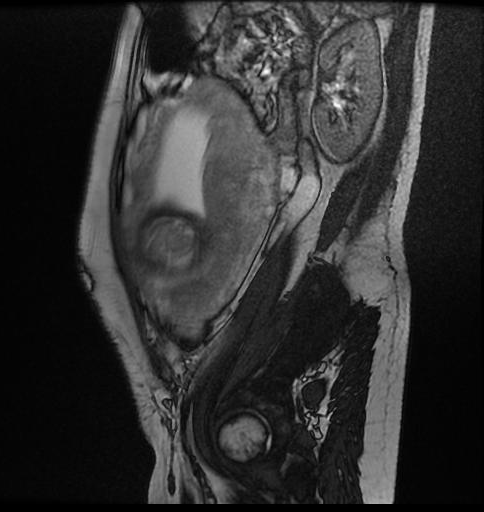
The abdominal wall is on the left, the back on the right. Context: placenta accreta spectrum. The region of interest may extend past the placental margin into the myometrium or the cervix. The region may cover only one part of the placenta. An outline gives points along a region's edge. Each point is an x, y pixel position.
MRI of the pelvis in pregnancy, sagittal plane, balanced SSFP, slices from one side toward the other.
Image 1: placenta accreta region of interest, outline 233,148 266,150 278,177 274,204 245,275 196,344 156,321 148,292 190,281 215,259 204,166.
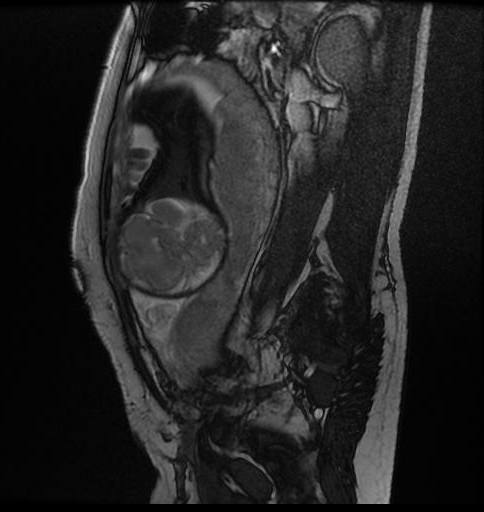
Image 2: region of interest, outline 229,95 251,95 271,118 280,147 279,178 268,220 220,342 220,358 202,367 197,380 186,385 169,375 153,339 175,339 177,314 222,273 227,258 230,227 219,197 216,117.
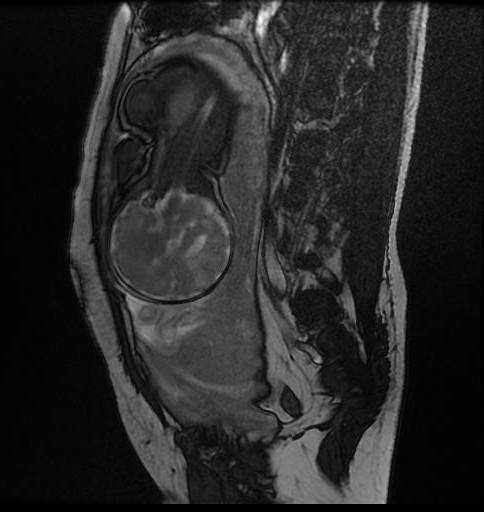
Image 3: region of interest, outline 250,102 265,113 268,133 266,188 254,272 264,340 260,375 268,386 254,401 259,410 276,417 278,424 266,441 248,438 235,428 227,432 213,420 175,419 145,379 135,355 135,335 140,334 159,353 167,357 177,354 187,337 206,322 209,306 233,272 239,240 223,182 232,161 240,112.
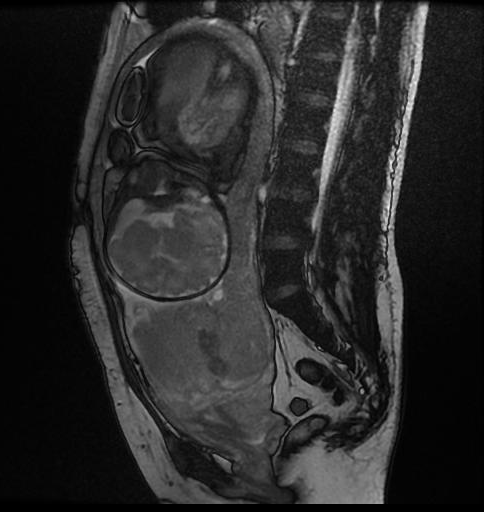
Image 4: region of interest, outline 265,127 271,130 258,190 256,256 273,333 270,407 280,420 268,450 244,460 207,448 163,419 126,329 152,307 220,303 233,244 229,191 249,141.
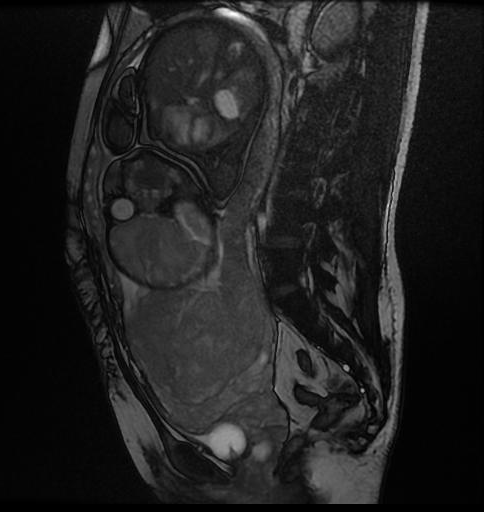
Image 5: region of interest, outline 261,173 267,182 254,214 255,248 259,277 278,319 272,394 286,415 285,438 272,440 226,420 196,431 167,417 131,365 122,333 125,314 140,298 218,290 226,208.
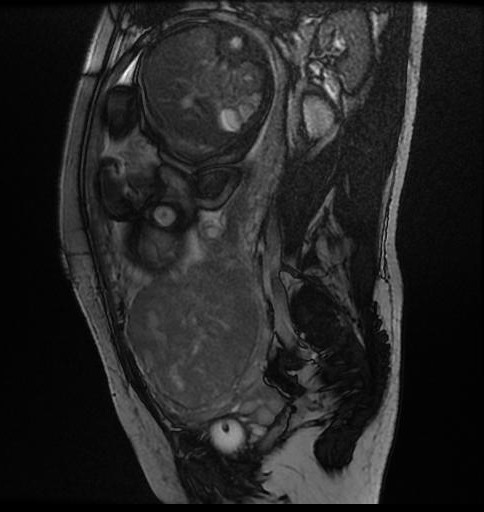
Image 6: region of interest, outline 255,186 268,186 261,280 272,327 263,378 284,396 266,422 221,416 185,425 167,417 150,394 126,342 123,318 144,286 200,263 228,231 232,199.
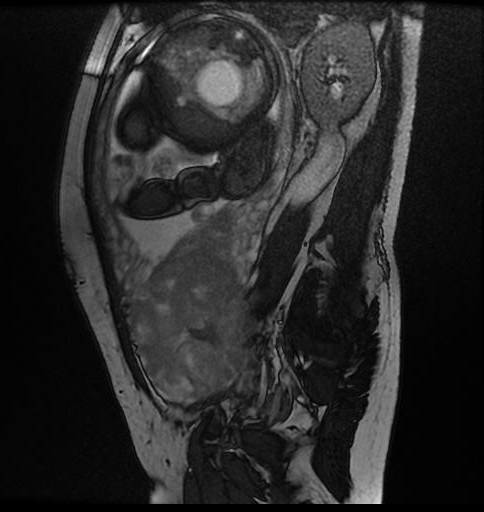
Image 7: region of interest, outline 231,204 270,206 241,294 256,315 248,354 233,384 186,409 158,394 139,361 127,333 130,286 187,231.
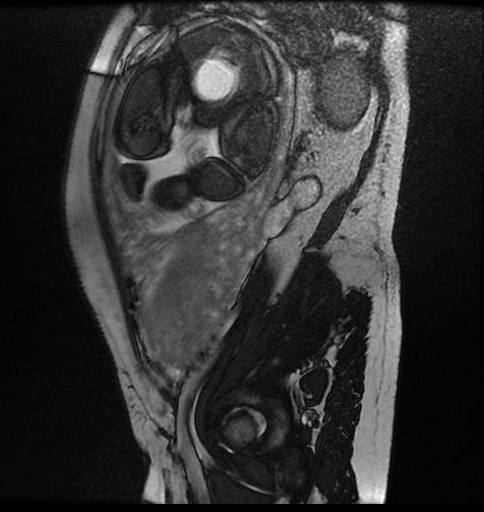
Image 8: region of interest, outline 236,204 263,208 251,253 212,339 188,372 171,380 145,356 133,318 147,265 184,227.